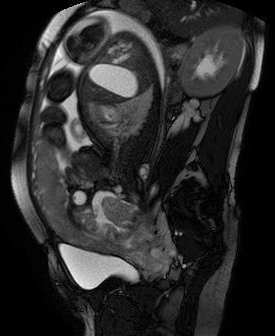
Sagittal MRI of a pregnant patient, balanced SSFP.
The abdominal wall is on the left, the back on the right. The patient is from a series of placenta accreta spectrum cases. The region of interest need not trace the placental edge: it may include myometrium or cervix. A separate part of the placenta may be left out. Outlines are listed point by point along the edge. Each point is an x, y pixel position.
Region of interest for placenta accreta: outline 36,131 54,151 58,177 64,192 64,210 71,225 93,239 124,246 121,255 113,255 69,243 55,234 50,227 32,189 32,154.
The region takes up about 3% of the picture's area. It is at most about 20% as thick as it is long.